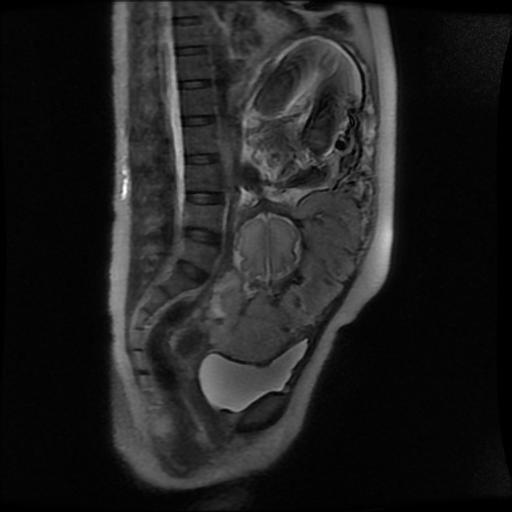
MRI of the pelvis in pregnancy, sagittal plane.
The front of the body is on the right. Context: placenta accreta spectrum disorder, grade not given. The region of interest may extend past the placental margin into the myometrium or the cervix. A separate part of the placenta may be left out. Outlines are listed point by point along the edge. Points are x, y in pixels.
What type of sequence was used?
Single-shot TSE.
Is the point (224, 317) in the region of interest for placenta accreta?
Yes, it lies within the region.
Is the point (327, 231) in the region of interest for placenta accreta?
Yes, it lies within the region.
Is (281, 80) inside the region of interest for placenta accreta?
No, it lies outside the region.
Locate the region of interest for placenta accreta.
Region of interest for placenta accreta: outline 361,175 298,201 298,264 272,291 244,301 240,278 222,262 210,291 175,319 167,335 185,364 195,371 204,357 219,353 264,366 309,335 358,269 369,237 377,184.